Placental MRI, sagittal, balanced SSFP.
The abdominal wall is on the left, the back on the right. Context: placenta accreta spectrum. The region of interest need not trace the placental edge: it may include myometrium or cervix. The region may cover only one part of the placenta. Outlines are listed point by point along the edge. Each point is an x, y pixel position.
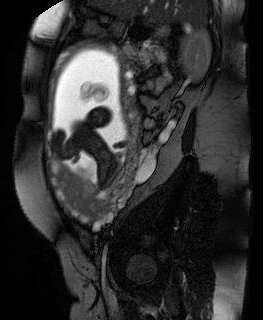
- The placental region of interest fills about 3% of the picture.
- It is at most about 45% as thick as it is long.
Position of the placental region of interest: outline (57, 158) (101, 188) (131, 172) (128, 194) (120, 208) (94, 229) (90, 222) (76, 217) (55, 192) (52, 162).